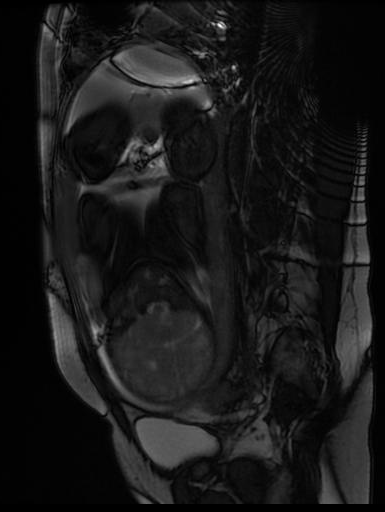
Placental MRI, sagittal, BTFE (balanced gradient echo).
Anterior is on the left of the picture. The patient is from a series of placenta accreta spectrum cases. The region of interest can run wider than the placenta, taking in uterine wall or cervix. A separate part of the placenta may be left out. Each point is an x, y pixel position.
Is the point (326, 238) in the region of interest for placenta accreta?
No, it is outside.
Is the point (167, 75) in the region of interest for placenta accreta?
No.
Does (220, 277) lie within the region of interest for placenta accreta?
Yes, it lies within the region.